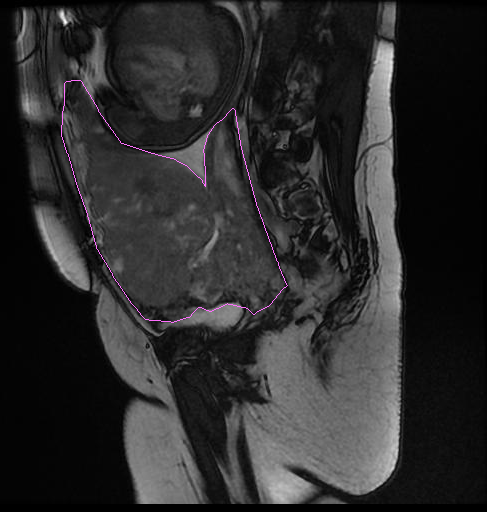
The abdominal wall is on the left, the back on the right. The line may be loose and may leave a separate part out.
MRI of the pelvis in pregnancy, sagittal plane, balanced turbo field echo, with an outline drawn in.
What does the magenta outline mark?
The placenta accreta region of interest. It spans about 45% of the picture's height. It takes up about 12% of the picture's area.